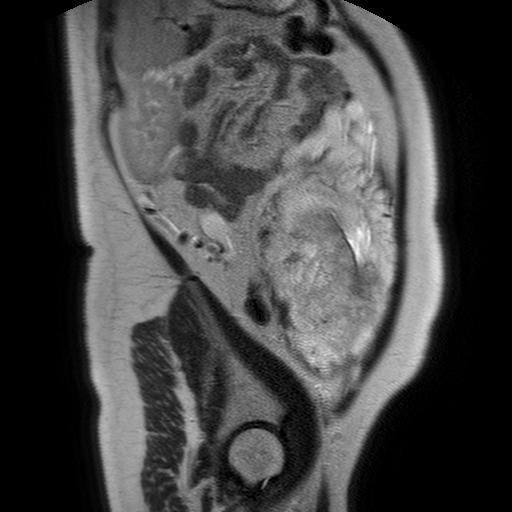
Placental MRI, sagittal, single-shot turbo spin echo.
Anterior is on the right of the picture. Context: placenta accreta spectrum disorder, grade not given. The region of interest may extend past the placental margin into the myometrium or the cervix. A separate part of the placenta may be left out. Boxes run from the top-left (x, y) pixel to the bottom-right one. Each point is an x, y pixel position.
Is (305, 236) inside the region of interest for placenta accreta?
Yes, it lies within the region.
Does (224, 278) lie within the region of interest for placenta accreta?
No, it lies outside the region.
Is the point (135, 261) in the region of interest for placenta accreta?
No, it is outside.
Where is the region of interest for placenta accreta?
Region of interest for placenta accreta: box (254, 188) to (390, 372).